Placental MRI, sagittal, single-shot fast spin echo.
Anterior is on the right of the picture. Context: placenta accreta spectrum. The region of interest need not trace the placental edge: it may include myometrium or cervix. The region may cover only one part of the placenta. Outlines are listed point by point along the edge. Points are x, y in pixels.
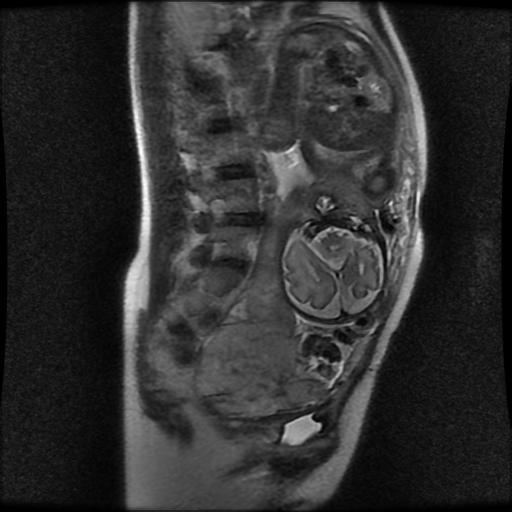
- From top to bottom the placenta accreta region of interest covers roughly 50% of the picture.
Position of the placenta accreta region of interest: outline (267, 162) (260, 172) (254, 267) (205, 339) (200, 362) (197, 391) (204, 409) (235, 420) (288, 416) (332, 392) (324, 382) (301, 378) (297, 369) (296, 336) (277, 267) (280, 207).